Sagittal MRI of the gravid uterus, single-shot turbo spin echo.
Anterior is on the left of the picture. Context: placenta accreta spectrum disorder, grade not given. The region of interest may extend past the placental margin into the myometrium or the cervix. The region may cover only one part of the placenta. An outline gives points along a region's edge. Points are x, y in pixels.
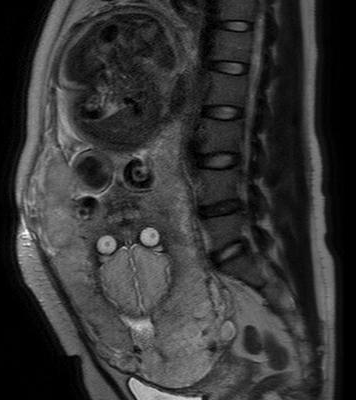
The placental region of interest spans about 65% of the picture's height. It takes up about 15% of the picture's area.
Placental region of interest: outline 187,131 182,165 207,263 227,290 235,332 198,382 174,389 123,372 102,358 33,239 23,197 28,171 53,146 73,176 71,209 82,231 99,300 133,333 141,338 154,335 153,320 170,302 178,262 168,209 155,178 156,151 166,136.